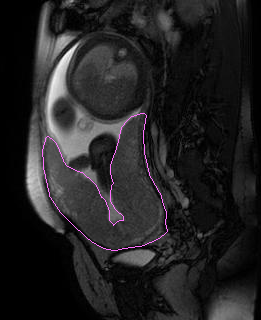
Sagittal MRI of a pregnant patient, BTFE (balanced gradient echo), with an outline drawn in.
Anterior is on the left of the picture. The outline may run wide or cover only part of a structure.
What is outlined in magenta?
The region of interest for placenta accreta. It fills about 10% of the picture. It spans about 40% of the picture's height.